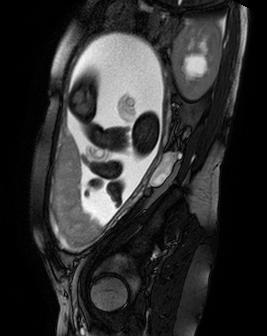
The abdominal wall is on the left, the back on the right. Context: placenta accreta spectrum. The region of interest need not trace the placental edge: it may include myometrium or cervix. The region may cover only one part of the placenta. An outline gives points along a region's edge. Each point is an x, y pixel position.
Sagittal MRI of a pregnant patient, balanced turbo field echo.
Region of interest for placenta accreta: outline 59,123 69,135 79,159 78,198 81,211 103,228 90,244 77,252 66,251 60,244 54,235 49,215 51,171.
- The region is at most about 30% as thick as it is long.
- It takes up about 4% of the picture's area.